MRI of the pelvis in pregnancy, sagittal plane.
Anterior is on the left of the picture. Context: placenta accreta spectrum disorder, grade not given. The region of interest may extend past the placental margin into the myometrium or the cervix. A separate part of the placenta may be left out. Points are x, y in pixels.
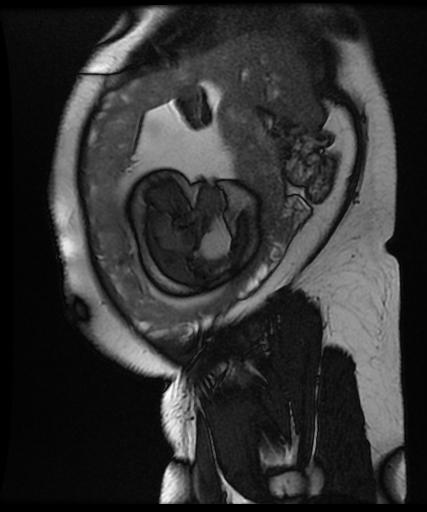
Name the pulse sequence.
Balanced steady-state free precession.
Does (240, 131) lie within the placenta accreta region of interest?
Yes.
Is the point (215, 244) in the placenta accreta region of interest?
No.